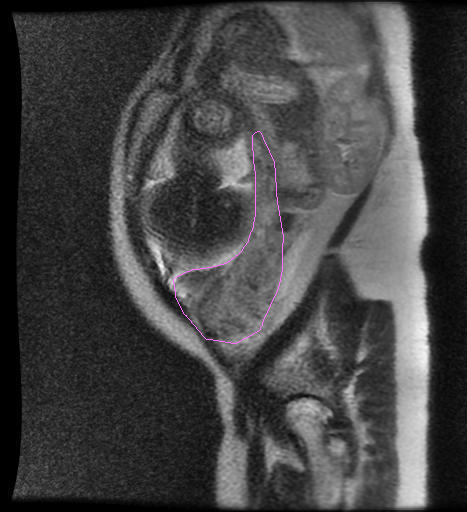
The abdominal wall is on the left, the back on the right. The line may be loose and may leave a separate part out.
MRI of the pelvis in pregnancy, sagittal plane, single-shot turbo spin echo, with an outline drawn in.
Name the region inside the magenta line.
The placenta accreta region of interest. From top to bottom the region covers roughly 40% of the picture. At its thickest the region measures about 35% of its long extent.